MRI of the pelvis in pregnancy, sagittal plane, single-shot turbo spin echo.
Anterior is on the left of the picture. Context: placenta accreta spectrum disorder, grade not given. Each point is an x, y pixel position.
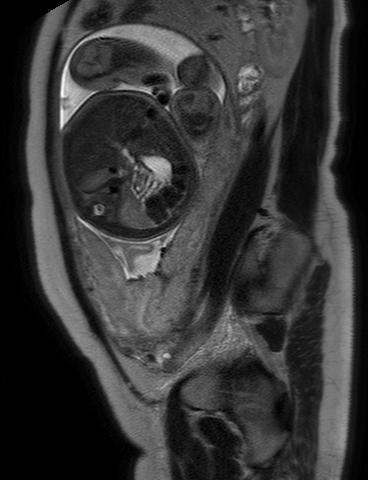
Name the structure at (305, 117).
Paraspinal muscle.
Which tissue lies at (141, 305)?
Placenta.
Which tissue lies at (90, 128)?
Fetal trunk.
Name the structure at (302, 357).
Gluteal muscle.